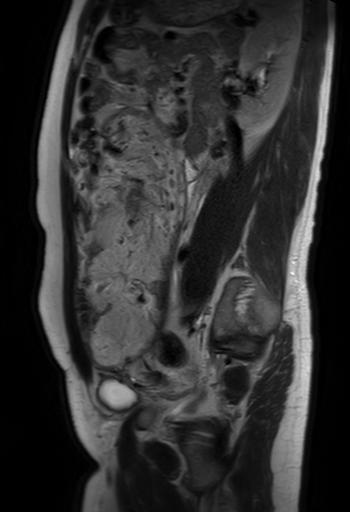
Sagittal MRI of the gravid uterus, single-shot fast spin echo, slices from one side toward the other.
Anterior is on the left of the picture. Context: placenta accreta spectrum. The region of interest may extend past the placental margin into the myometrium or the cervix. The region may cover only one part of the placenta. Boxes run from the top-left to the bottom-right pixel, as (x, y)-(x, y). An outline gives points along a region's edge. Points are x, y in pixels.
Image 1: region of interest for placenta accreta, box (76, 145)-(185, 370).
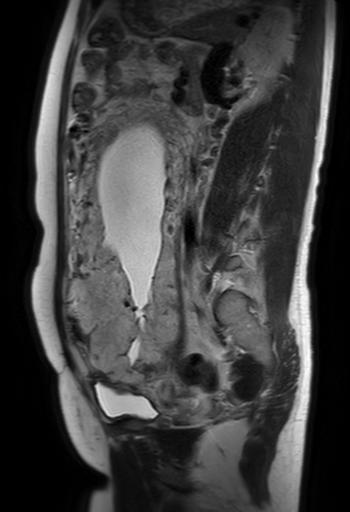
Image 2: region of interest, outline (90, 181) (95, 182) (102, 215) (99, 243) (118, 257) (119, 273) (124, 275) (129, 292) (135, 328) (124, 350) (129, 366) (139, 358) (140, 326) (145, 326) (170, 220) (176, 238) (181, 304) (181, 334) (170, 368) (184, 387) (180, 405) (169, 413) (158, 410) (143, 395) (118, 392) (96, 379) (67, 321) (68, 257) (78, 206).
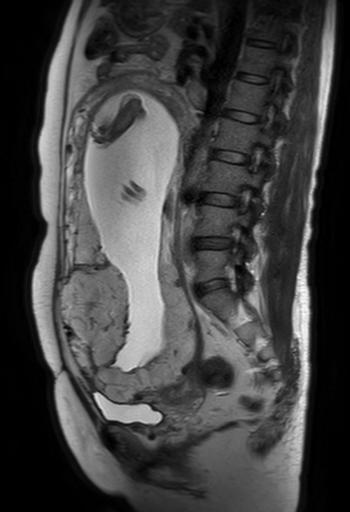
Image 3: region of interest, outline (78, 186) (84, 187) (85, 207) (98, 232) (101, 250) (117, 268) (125, 295) (126, 337) (108, 368) (132, 372) (153, 363) (163, 351) (166, 309) (159, 259) (165, 235) (176, 252) (201, 341) (195, 374) (201, 386) (201, 403) (186, 413) (166, 413) (148, 402) (111, 400) (87, 379) (67, 344) (60, 286) (65, 215).
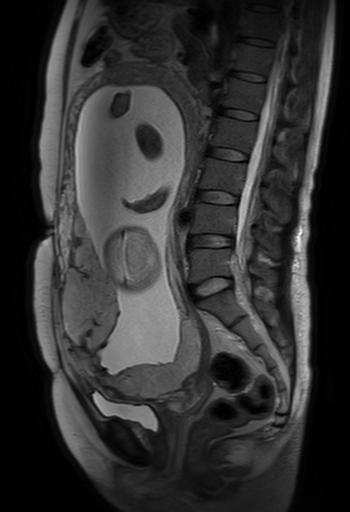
Image 4: region of interest, outline (67, 197) (115, 293) (116, 316) (96, 351) (111, 374) (174, 360) (181, 335) (178, 305) (205, 332) (208, 356) (204, 371) (210, 383) (193, 404) (179, 412) (173, 414) (156, 402) (121, 399) (103, 392) (71, 351) (60, 324) (57, 255) (58, 210).
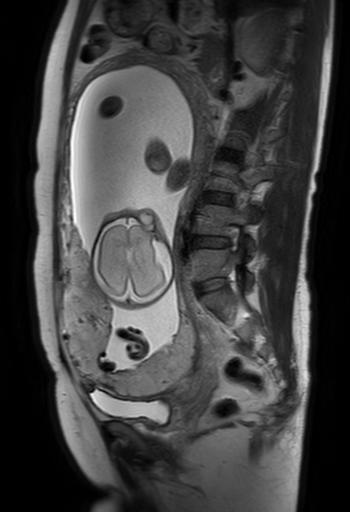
Image 5: region of interest, outline (67, 219) (88, 261) (96, 291) (107, 302) (109, 324) (100, 361) (114, 373) (128, 371) (171, 345) (180, 308) (179, 273) (212, 367) (203, 397) (186, 400) (114, 393) (90, 382) (68, 354) (59, 311) (60, 231).
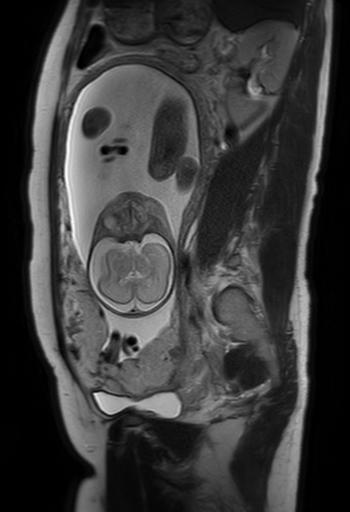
Image 6: region of interest, outline (65, 239) (106, 325) (100, 346) (106, 361) (115, 366) (137, 361) (141, 351) (172, 325) (181, 304) (209, 367) (198, 388) (169, 389) (133, 400) (83, 383) (67, 354) (61, 325) (58, 250).
The region is largest on image 1.